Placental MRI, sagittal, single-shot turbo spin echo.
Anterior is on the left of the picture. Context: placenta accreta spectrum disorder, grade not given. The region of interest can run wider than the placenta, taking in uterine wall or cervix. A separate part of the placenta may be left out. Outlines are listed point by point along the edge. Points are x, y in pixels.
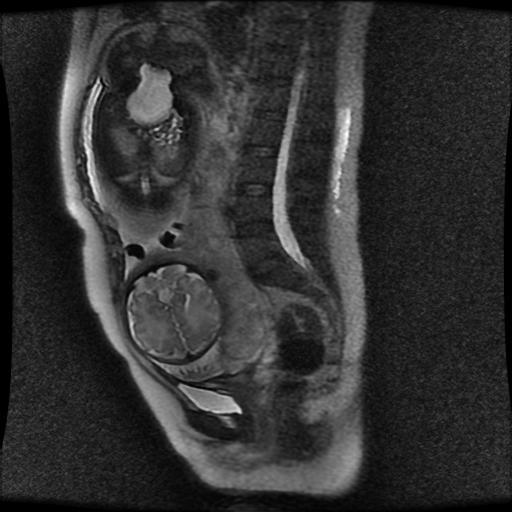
- At its thickest the region of interest for placenta accreta measures about 20% of its long extent.
Position of the region of interest for placenta accreta: outline (235, 101) (236, 154) (224, 213) (244, 271) (272, 303) (272, 349) (281, 367) (277, 378) (260, 393) (233, 390) (208, 378) (224, 372) (223, 341) (230, 313) (214, 281) (220, 273) (201, 259) (185, 238) (197, 176).